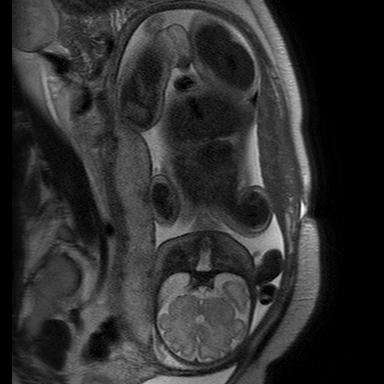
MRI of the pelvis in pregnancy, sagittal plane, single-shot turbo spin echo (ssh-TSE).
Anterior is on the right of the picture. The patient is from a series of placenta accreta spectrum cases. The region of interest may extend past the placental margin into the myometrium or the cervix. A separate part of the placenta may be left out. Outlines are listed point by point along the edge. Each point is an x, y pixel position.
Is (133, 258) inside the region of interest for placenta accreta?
Yes, it is inside.
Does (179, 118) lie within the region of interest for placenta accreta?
No, it is outside.
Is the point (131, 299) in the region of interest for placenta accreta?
Yes.
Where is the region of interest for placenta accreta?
Region of interest for placenta accreta: outline 108,123 105,179 117,238 108,303 127,339 127,350 111,362 93,366 85,376 126,383 154,370 146,285 152,241 145,190 151,164 141,134.